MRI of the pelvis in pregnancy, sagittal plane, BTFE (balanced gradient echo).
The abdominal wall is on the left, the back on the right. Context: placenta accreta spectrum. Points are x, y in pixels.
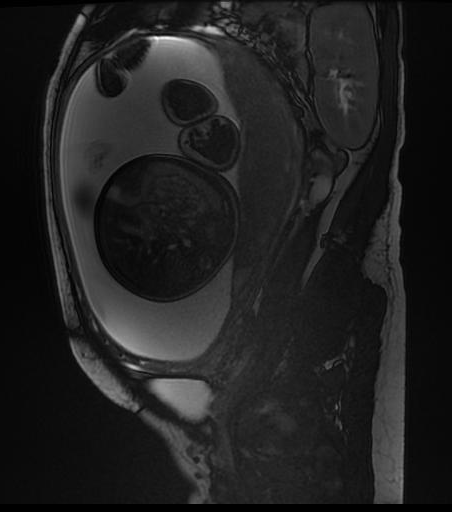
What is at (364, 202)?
Paraspinal muscle.
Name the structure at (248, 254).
Placenta.
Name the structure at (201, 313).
Amniotic fluid.
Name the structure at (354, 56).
Maternal kidney.